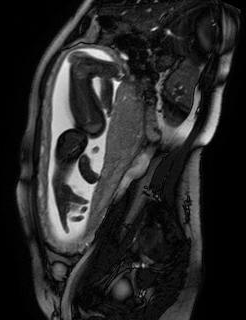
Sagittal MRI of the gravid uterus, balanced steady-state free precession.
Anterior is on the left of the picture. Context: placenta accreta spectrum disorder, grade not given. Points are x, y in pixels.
Position of the maternal bowel: (134, 45).
Position of the fetal limb: (95, 66).
Position of the maternal kidney: (184, 78).
Position of the amniotic fluid: (60, 102) and (82, 188).
Position of the placenta: (130, 135).
Position of the hip bone: (164, 212).
Position of the gluteal muscle: (167, 283).
Position of the hip or thigh muscle: (92, 296).